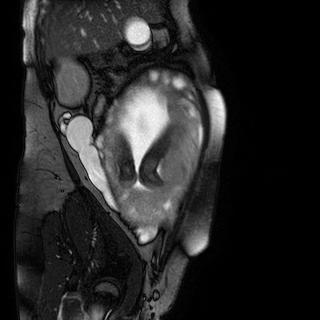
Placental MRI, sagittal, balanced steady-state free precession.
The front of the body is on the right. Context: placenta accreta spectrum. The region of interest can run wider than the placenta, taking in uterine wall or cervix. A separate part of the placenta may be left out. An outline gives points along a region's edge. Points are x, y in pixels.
From top to bottom the region of interest for placenta accreta covers roughly 40% of the picture.
{"region of interest for placenta accreta": "outline 178,94 170,94 168,113 182,128 179,141 166,155 161,168 164,187 151,192 123,188 112,157 113,135 110,126 104,133 110,183 125,222 136,225 159,224 171,214 189,184 200,153 202,126 197,107 191,100"}